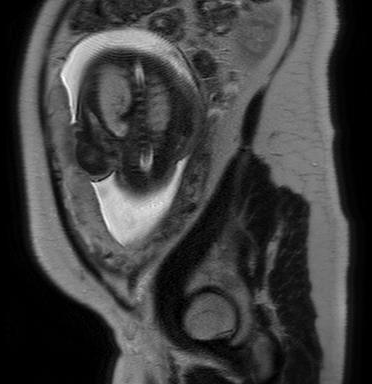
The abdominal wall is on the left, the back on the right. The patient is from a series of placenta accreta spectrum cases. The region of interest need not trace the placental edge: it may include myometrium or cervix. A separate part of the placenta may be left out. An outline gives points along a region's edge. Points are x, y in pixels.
Placental MRI, sagittal, single-shot turbo spin echo.
Position of the region of interest for placenta accreta: outline 54,73 65,90 69,116 63,133 67,158 95,192 104,223 120,245 98,246 84,239 66,209 44,116 43,93.
The region takes up about 3% of the picture's area. It is at most about 20% as thick as it is long.